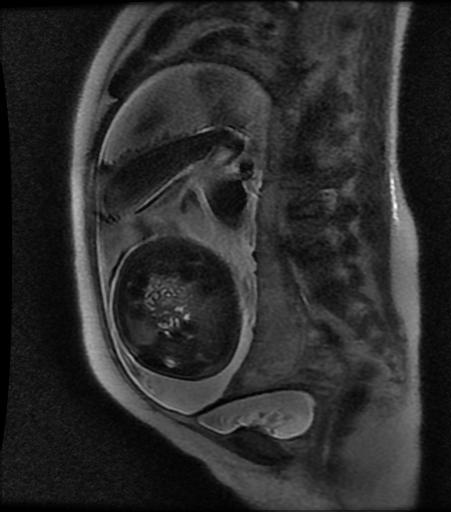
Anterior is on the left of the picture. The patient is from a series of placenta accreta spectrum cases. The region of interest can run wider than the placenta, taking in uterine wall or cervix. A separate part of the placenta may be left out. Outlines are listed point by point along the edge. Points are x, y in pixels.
Placental MRI, sagittal, single-shot TSE.
Position of the placental region of interest: outline (275, 107) (283, 135) (275, 228) (306, 315) (344, 364) (342, 384) (334, 389) (290, 385) (225, 396) (249, 357) (258, 327) (257, 220).
Measurements: The region takes up about 5% of the picture's area.